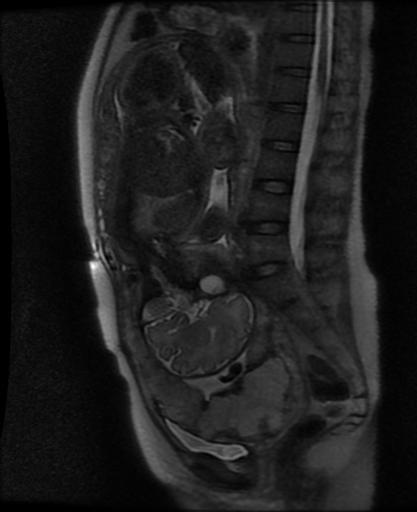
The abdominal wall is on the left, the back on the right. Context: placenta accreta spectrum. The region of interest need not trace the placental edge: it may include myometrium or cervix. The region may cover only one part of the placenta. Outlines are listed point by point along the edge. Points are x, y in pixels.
Sagittal MRI of the gravid uterus, single-shot TSE.
Position of the placental region of interest: outline 109,234 126,249 142,280 136,314 147,353 167,376 195,387 206,398 232,385 246,367 258,295 277,312 303,376 303,406 269,446 254,449 204,440 170,421 152,400 127,342.
The region takes up about 6% of the picture's area.